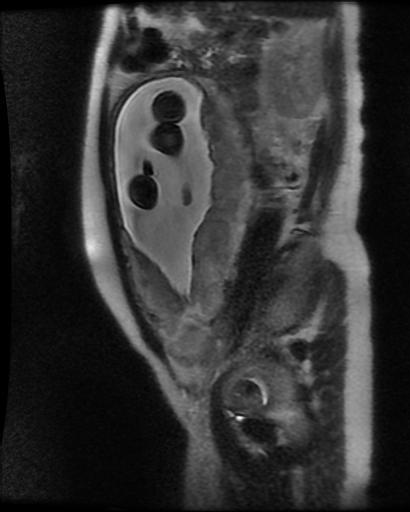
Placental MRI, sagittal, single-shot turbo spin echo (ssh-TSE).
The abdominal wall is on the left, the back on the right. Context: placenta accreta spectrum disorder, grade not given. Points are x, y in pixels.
Maternal bowel: (131, 41).
Maternal kidney: (291, 81).
Amniotic fluid: (170, 176).
Iliopsoas muscle: (259, 283).
Hip or thigh muscle: (268, 475).